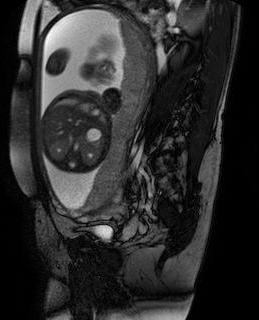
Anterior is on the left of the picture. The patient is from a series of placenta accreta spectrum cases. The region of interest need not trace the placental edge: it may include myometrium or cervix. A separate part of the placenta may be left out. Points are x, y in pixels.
Sagittal MRI of a pregnant patient, balanced turbo field echo.
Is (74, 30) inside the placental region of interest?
No.
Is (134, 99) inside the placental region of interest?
Yes, it is inside.
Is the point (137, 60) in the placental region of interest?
Yes, it is inside.